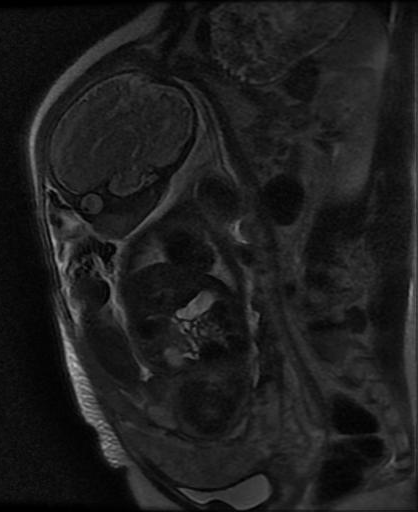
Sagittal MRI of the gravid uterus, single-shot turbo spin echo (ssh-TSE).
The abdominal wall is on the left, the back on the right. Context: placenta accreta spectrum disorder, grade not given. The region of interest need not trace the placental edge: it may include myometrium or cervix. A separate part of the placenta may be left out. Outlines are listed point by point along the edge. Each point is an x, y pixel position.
Placenta accreta region of interest: outline (269, 296) (312, 388) (325, 446) (309, 482) (289, 485) (256, 474) (227, 489) (194, 491) (129, 446) (79, 344) (94, 366) (137, 408) (197, 440) (230, 438) (247, 424) (255, 407) (262, 360) (258, 330).
The region fills about 8% of the picture.